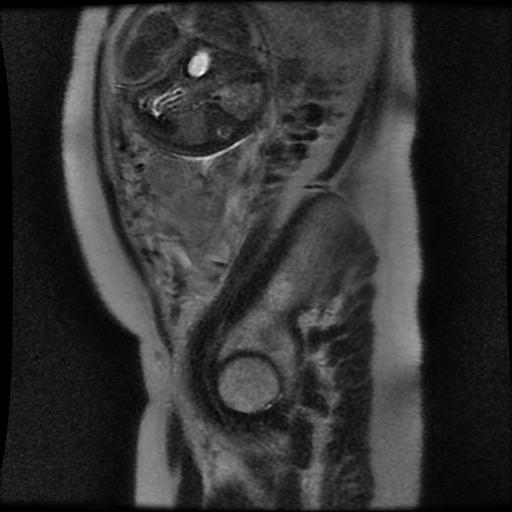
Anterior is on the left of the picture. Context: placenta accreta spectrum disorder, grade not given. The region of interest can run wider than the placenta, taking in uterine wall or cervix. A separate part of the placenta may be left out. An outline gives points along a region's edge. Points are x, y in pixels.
Placental MRI, sagittal, single-shot fast spin echo.
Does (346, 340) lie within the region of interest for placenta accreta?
No, it is outside.
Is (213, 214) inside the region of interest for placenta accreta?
Yes, it is inside.
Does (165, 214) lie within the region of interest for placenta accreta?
Yes, it is inside.
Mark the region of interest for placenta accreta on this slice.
Region of interest for placenta accreta: outline 271,129 253,213 229,269 201,294 159,272 130,228 120,193 123,175 149,153 194,161 208,174 220,157.